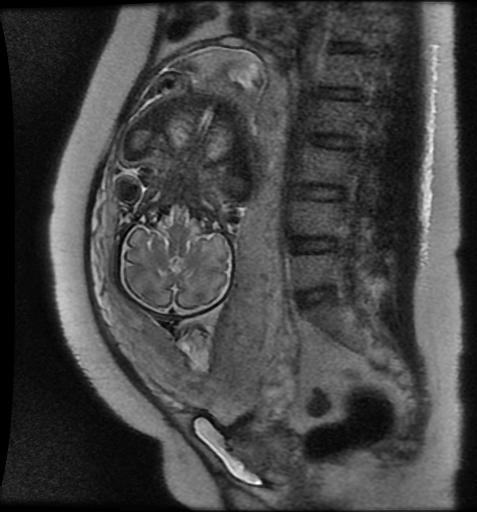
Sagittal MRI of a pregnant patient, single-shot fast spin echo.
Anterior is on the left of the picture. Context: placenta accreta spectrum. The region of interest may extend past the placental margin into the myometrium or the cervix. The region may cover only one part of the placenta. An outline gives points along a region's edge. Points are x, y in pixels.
Placental region of interest: outline 289,79 283,263 294,378 280,425 296,437 296,465 289,476 260,479 230,455 217,417 168,406 140,378 116,347 100,294 108,255 131,305 159,324 189,372 207,372 211,326 227,307 245,221 275,153 265,151 259,100.
Measurements: From top to bottom the region covers roughly 80% of the picture. It fills about 11% of the picture.